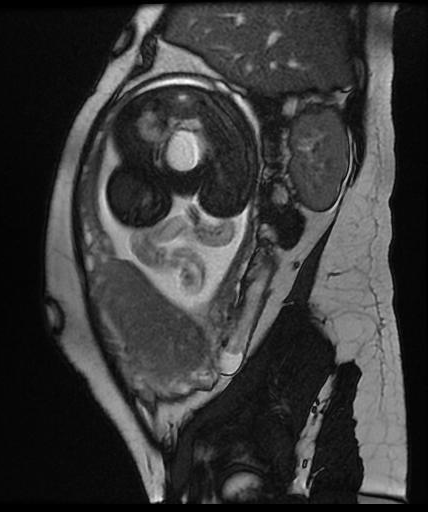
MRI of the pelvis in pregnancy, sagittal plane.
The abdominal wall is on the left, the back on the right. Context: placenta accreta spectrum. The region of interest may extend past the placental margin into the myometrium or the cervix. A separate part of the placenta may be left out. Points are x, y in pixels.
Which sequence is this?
Balanced steady-state free precession.
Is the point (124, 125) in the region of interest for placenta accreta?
No, it lies outside the region.
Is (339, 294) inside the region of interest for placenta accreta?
No.
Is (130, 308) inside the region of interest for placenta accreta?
Yes, it is inside.